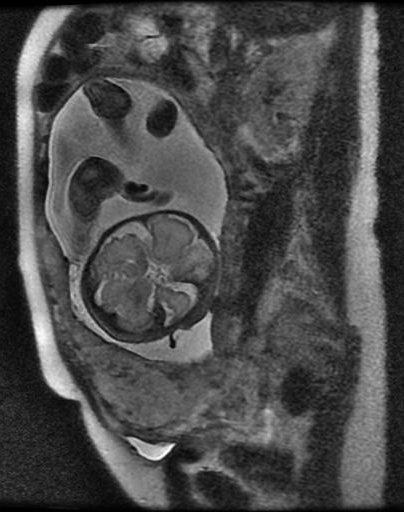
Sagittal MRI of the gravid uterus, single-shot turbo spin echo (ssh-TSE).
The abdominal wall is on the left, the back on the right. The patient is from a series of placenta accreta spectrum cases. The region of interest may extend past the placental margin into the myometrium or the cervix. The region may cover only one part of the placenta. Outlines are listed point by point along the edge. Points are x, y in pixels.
The region of interest for placenta accreta spans about 45% of the picture's height. It takes up about 9% of the picture's area.
{"region of interest for placenta accreta": "outline 233,219 238,313 247,343 265,365 272,418 249,436 217,427 161,438 132,433 105,410 73,352 48,271 45,226 66,261 74,313 99,338 157,361 201,364 211,362"}